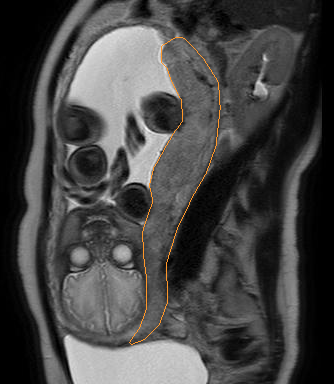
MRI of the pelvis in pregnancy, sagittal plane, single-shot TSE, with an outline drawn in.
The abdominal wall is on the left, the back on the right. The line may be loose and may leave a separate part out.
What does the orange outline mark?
The placenta accreta region of interest. It fills about 8% of the picture.